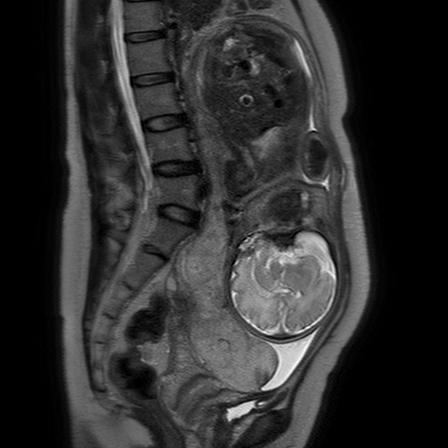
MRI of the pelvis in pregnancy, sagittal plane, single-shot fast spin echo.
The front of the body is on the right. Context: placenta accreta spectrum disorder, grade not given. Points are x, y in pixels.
{"maternal vertebral body": "(149, 57), (153, 100) and (174, 144)", "fetal trunk": "(237, 130)", "rectum or sigmoid colon": "(149, 323) and (138, 381)", "amniotic fluid": "(293, 352)", "placenta": "(243, 374)", "cervix": "(187, 408)"}